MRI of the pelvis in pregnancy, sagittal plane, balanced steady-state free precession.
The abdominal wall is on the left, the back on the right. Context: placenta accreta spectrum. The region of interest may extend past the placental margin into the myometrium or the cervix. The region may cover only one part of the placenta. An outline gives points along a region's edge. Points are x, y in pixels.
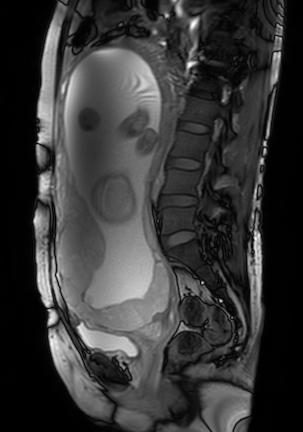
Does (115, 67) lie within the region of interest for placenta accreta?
No, it is outside.
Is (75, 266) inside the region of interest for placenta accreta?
Yes.
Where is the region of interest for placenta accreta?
Region of interest for placenta accreta: outline (63, 170) (68, 172) (83, 205) (103, 235) (103, 257) (83, 292) (83, 300) (90, 308) (106, 309) (141, 299) (147, 293) (154, 274) (154, 255) (143, 219) (146, 194) (149, 199) (162, 258) (178, 289) (176, 329) (164, 343) (149, 347) (130, 335) (95, 329) (85, 324) (67, 303) (57, 282) (55, 244) (54, 186).